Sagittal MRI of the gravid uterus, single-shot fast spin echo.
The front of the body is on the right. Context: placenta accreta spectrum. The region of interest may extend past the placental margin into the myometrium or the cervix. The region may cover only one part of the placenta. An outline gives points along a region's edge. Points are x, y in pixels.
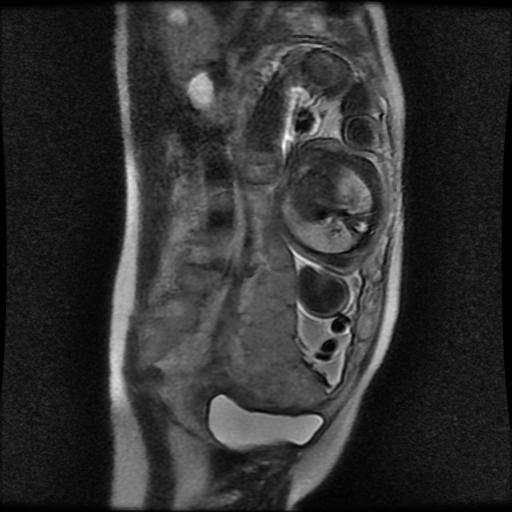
Measurements: The region of interest for placenta accreta is at most about 35% as thick as it is long.
Region of interest for placenta accreta: outline (266, 190) (244, 197) (248, 232) (220, 311) (215, 372) (244, 409) (303, 412) (324, 404) (326, 391) (293, 341) (296, 281) (266, 208).